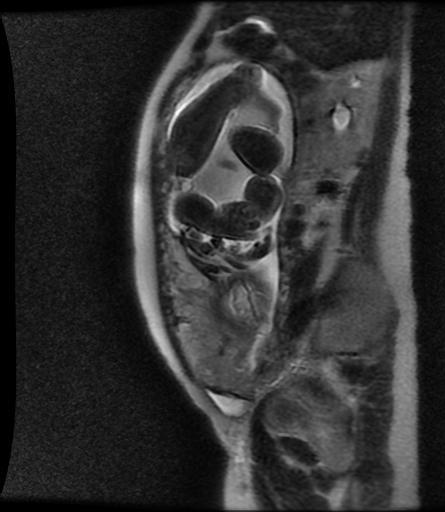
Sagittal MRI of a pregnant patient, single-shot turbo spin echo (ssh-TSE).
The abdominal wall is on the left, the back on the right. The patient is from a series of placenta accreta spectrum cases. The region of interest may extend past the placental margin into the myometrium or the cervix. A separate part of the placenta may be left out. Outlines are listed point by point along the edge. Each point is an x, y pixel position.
Region of interest for placenta accreta: outline 161,224 206,278 215,308 237,336 248,340 247,364 252,372 282,332 284,356 279,368 249,396 203,386 192,371 162,285.
Measurements: From top to bottom the region covers roughly 35% of the picture. At its thickest the region measures about 30% of its long extent.